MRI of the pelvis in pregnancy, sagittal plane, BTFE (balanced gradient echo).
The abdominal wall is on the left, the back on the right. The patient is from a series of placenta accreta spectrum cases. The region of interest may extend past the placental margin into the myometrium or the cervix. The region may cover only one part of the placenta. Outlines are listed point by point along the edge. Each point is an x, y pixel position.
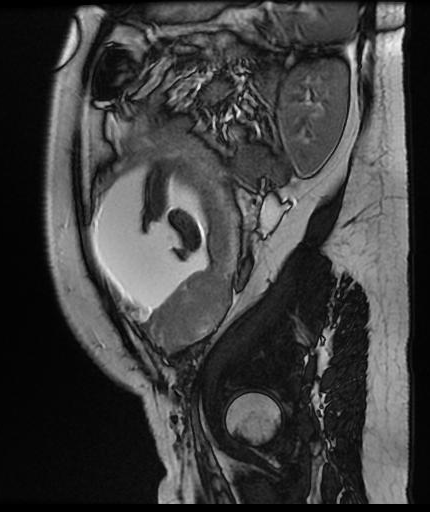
Placenta accreta region of interest: outline 188,135 221,161 238,207 240,255 231,305 220,321 207,337 168,354 145,339 136,321 147,322 184,278 210,266 200,191 177,172 171,156 174,140.
The region takes up about 4% of the picture's area. It is at most about 25% as thick as it is long.